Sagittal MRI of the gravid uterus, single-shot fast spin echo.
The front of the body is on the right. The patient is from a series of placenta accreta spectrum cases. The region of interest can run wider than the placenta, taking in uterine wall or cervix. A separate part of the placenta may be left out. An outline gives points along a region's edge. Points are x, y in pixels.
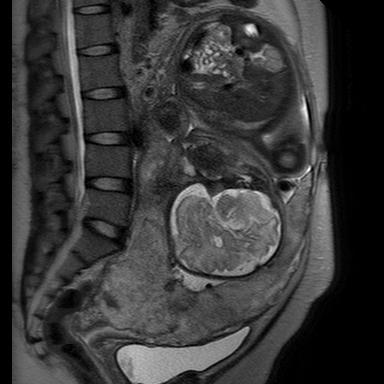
Measurements: The placental region of interest takes up about 12% of the picture's area. From top to bottom the region covers roughly 60% of the picture.
Position of the placental region of interest: outline (144, 113) (149, 131) (138, 158) (135, 231) (120, 262) (105, 267) (96, 300) (76, 318) (78, 333) (97, 347) (122, 340) (176, 345) (239, 330) (269, 308) (292, 277) (304, 249) (310, 173) (286, 204) (287, 239) (269, 269) (208, 290) (189, 290) (174, 279) (161, 204) (178, 175) (180, 157).